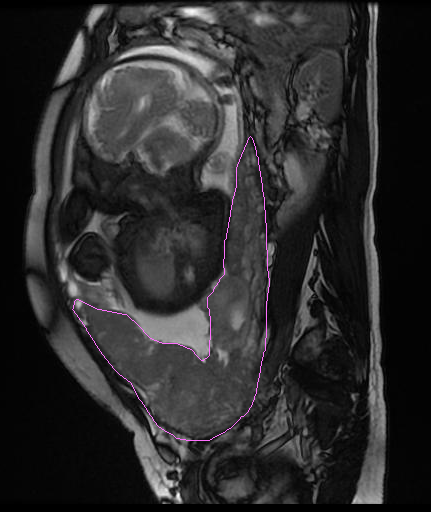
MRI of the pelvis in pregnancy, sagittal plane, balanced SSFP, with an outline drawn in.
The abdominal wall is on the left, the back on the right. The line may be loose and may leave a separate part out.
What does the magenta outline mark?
The placental region of interest. It takes up about 9% of the picture's area.